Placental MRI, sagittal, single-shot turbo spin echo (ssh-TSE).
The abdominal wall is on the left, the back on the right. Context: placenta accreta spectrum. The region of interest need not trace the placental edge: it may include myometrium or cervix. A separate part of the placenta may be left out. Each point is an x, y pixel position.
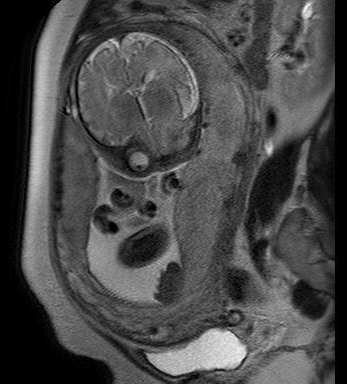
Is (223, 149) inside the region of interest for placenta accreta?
Yes.
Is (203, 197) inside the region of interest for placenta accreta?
Yes, it lies within the region.
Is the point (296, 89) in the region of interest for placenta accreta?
No.